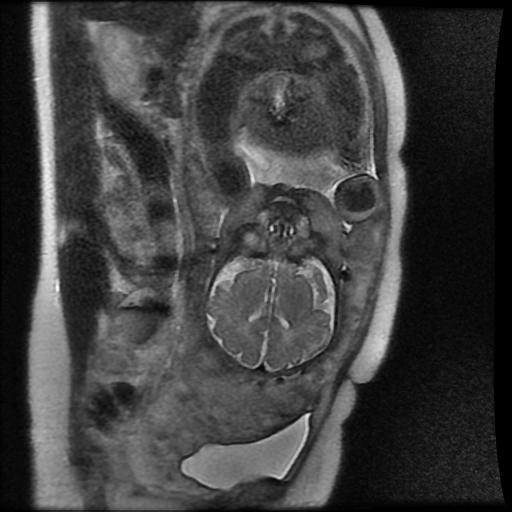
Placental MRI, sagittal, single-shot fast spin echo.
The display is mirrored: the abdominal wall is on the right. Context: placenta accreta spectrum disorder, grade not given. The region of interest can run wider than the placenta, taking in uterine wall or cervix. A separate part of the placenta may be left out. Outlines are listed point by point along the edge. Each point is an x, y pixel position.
Placenta accreta region of interest: outline 186,129 190,265 169,367 171,387 177,414 192,443 245,441 290,425 331,382 357,326 379,246 366,223 351,235 335,325 317,357 278,383 240,373 212,342 204,312 205,276 219,229 218,204.
- The region spans about 60% of the picture's height.
- It fills about 7% of the picture.